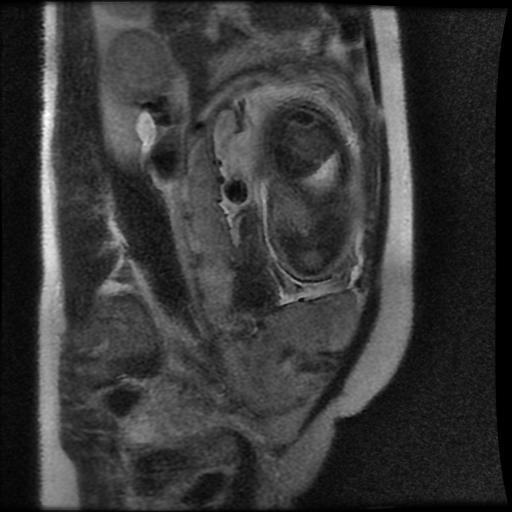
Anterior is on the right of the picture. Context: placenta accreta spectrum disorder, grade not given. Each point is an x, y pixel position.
Sagittal MRI of a pregnant patient, single-shot turbo spin echo.
Position of the paraspinal muscle: (82, 125).
Position of the subcutaneous fat: (367, 377) and (62, 478).